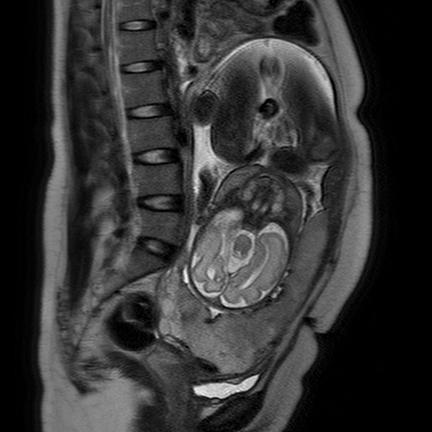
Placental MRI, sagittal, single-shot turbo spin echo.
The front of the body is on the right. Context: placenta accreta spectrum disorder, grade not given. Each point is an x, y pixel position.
{"fetal trunk": "(230, 124)", "maternal vertebral body": "(155, 184)", "fetal brain": "(273, 245) and (227, 283)", "placenta": "(299, 281) and (240, 345)", "pubic bone": "(247, 405)"}